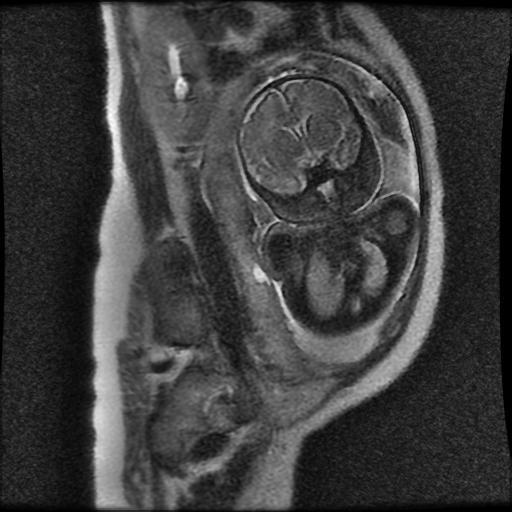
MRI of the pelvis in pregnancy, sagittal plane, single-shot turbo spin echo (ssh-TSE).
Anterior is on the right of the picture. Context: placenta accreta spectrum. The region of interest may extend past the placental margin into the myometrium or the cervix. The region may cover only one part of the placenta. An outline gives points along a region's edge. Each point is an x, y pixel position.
At its thickest the region of interest for placenta accreta measures about 15% of its long extent. It fills about 4% of the picture.
Position of the region of interest for placenta accreta: outline 255,65 216,99 207,133 204,178 244,323 245,351 262,379 285,386 340,372 353,364 314,363 300,350 250,248 230,129 237,99 260,82.